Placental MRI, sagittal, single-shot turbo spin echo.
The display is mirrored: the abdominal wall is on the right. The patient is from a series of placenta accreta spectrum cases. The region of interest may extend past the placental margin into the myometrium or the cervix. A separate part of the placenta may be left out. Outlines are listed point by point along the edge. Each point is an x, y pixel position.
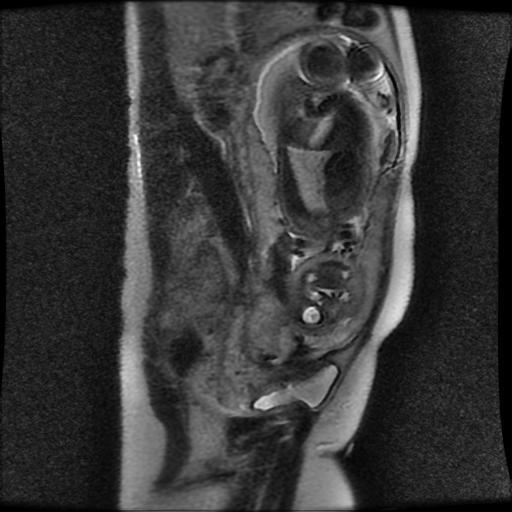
The placental region of interest spans about 55% of the picture's height. It fills about 4% of the picture.
Position of the placental region of interest: outline 245,113 227,133 250,204 251,247 227,334 226,390 260,387 276,374 294,340 270,278 271,252 282,232 273,163 257,123.